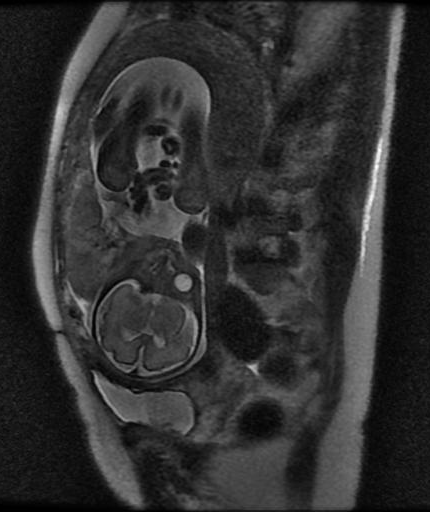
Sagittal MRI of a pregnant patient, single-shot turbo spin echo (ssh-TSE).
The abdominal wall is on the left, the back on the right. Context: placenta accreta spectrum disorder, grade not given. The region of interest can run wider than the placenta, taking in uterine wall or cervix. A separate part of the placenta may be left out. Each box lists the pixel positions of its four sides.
{"placental region of interest": "box left=60, top=181, right=122, bottom=300"}
The region fills about 2% of the picture.